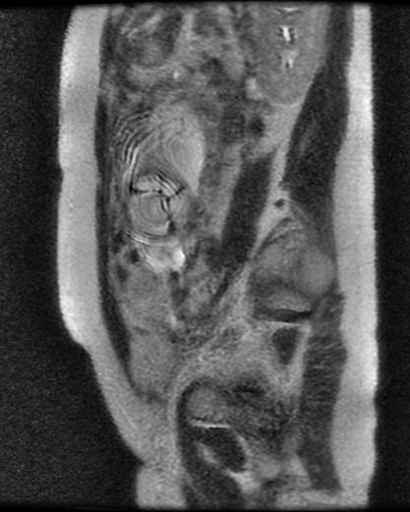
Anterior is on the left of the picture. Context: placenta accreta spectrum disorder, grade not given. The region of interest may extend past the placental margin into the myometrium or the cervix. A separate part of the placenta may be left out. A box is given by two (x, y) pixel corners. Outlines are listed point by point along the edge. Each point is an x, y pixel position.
MRI of the pelvis in pregnancy, sagittal plane, single-shot turbo spin echo, slices from one side toward the other.
Image 1: region of interest for placenta accreta, box (121, 248)-(215, 334).
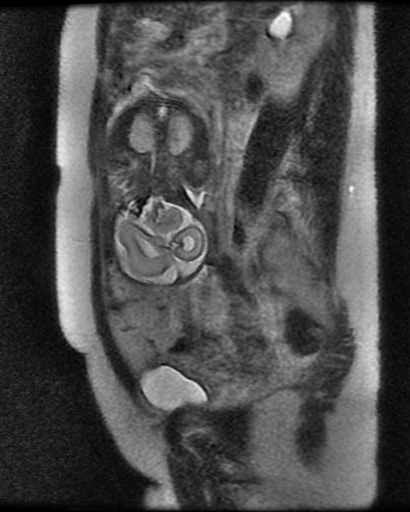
Image 2: region of interest, outline (211, 268) (233, 329) (254, 359) (251, 366) (210, 368) (144, 333) (122, 310) (113, 279) (113, 270) (137, 286) (171, 287) (199, 280).
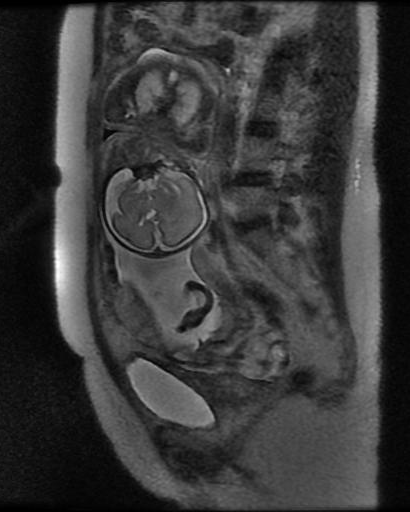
Image 3: region of interest, outline (219, 199) (222, 230) (234, 268) (283, 335) (287, 362) (277, 380) (230, 373) (202, 375) (174, 363) (111, 309) (100, 284) (119, 287) (124, 279) (139, 296) (165, 346) (173, 351) (206, 342) (217, 327) (221, 305) (219, 291) (199, 272) (194, 247).
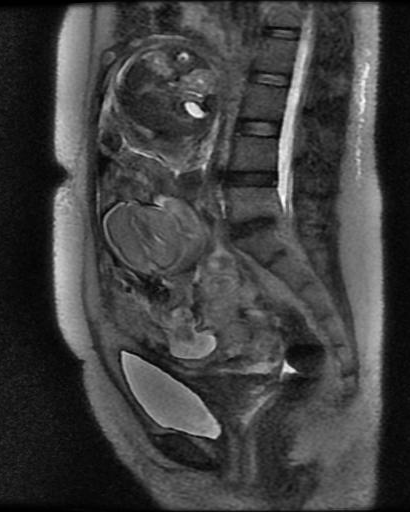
Image 4: region of interest, outline (210, 184) (222, 232) (267, 299) (284, 345) (267, 395) (250, 406) (225, 408) (208, 398) (120, 326) (104, 304) (105, 249) (129, 300) (154, 320) (172, 353) (187, 360) (214, 353) (217, 341) (200, 325) (197, 296) (197, 276) (212, 246) (204, 209).
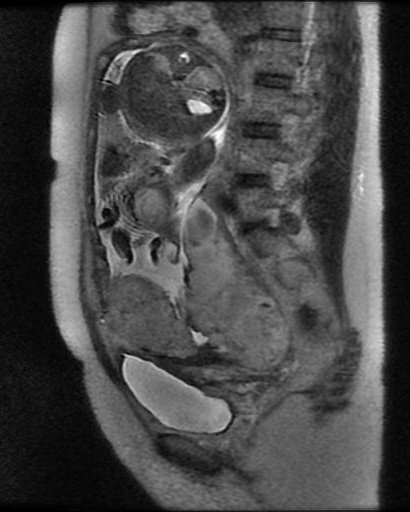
Image 5: region of interest, outline (206, 185) (215, 190) (258, 286) (290, 329) (291, 376) (257, 400) (210, 397) (157, 365) (107, 326) (97, 303) (109, 277) (147, 276) (194, 342) (207, 343) (185, 314) (192, 274) (185, 220).
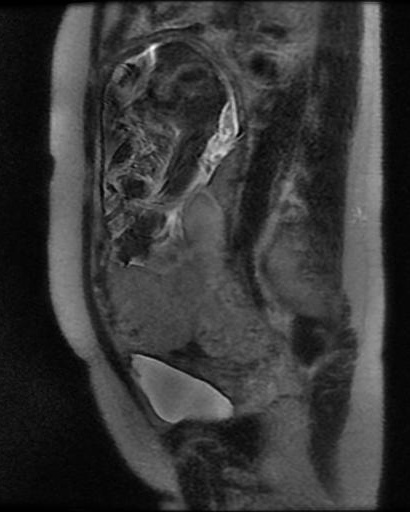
Image 6: region of interest, outline (236, 153) (243, 164) (228, 224) (236, 274) (259, 318) (284, 339) (284, 353) (262, 387) (227, 401) (197, 375) (121, 342) (96, 296) (96, 271) (105, 257) (116, 265) (144, 266) (150, 254) (167, 247) (194, 191).
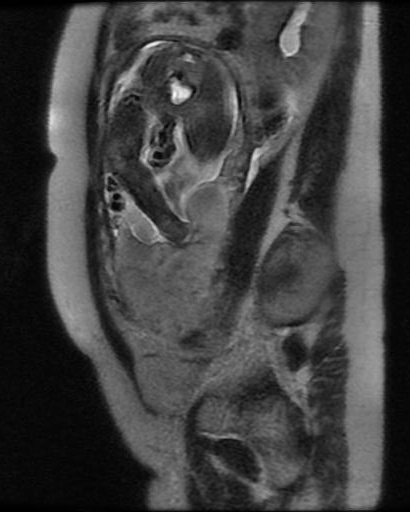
Image 7: region of interest, outline (235, 178) (241, 180) (227, 210) (220, 302) (201, 330) (172, 340) (131, 319) (121, 300) (118, 231) (123, 225) (141, 242) (189, 246) (194, 222) (188, 200) (211, 181).
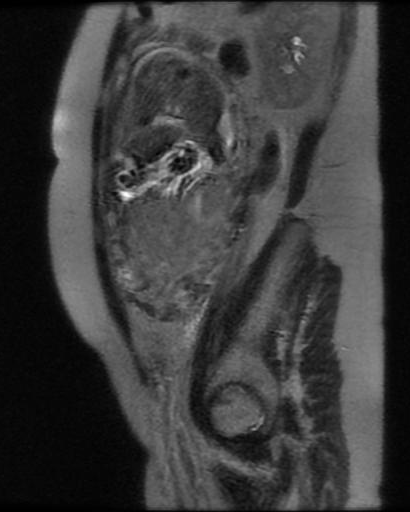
Image 8: region of interest, outline (239, 140) (244, 183) (208, 288) (196, 308) (181, 315) (141, 310) (123, 295) (108, 258) (105, 185) (124, 204) (145, 192) (176, 196) (225, 168).
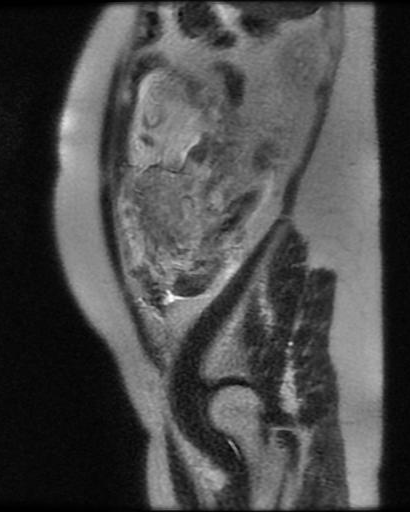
Image 9: region of interest, box (120, 141)-(233, 294).